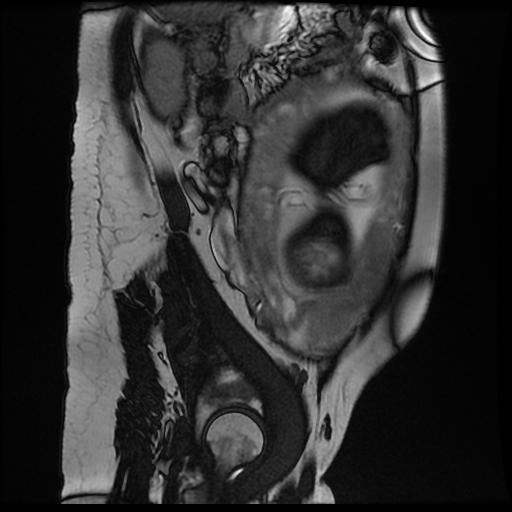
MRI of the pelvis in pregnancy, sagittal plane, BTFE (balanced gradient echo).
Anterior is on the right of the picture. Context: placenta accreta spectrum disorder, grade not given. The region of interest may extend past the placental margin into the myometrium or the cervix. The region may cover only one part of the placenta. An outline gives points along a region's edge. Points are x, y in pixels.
Placental region of interest: outline 312,82 283,86 254,111 251,154 241,192 241,238 258,327 268,329 304,355 321,357 351,334 377,295 396,247 396,231 392,219 371,221 366,231 365,269 342,299 300,300 284,290 276,269 274,239 278,168 293,134 311,111 315,100.
The region takes up about 6% of the picture's area. From top to bottom the region covers roughly 55% of the picture.